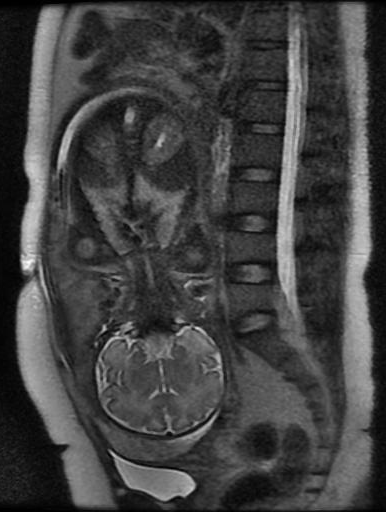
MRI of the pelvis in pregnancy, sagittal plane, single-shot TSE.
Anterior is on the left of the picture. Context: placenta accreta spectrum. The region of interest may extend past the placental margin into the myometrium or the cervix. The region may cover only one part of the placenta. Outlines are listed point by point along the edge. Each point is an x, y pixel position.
The placental region of interest spans about 60% of the picture's height.
Placental region of interest: outline 56,175 60,230 71,261 109,289 109,317 93,351 96,405 118,431 147,441 184,444 206,437 215,428 227,451 244,463 228,474 155,466 133,459 111,450 92,423 65,357 60,306 48,271 45,231.